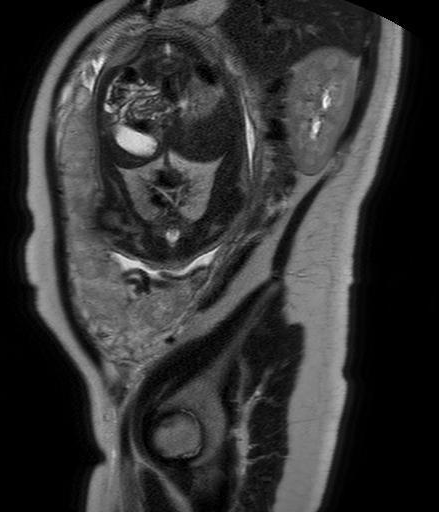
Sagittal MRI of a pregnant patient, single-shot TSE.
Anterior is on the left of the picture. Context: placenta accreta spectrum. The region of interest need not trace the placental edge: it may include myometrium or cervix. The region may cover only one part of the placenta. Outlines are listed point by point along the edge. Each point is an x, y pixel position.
At its thickest the placental region of interest measures about 25% of its long extent. It fills about 6% of the picture.
Position of the placental region of interest: outline (74, 110) (85, 120) (95, 164) (87, 220) (120, 272) (126, 298) (137, 300) (172, 287) (208, 267) (197, 300) (172, 339) (147, 362) (121, 362) (101, 352) (84, 328) (71, 286) (56, 146) (62, 119).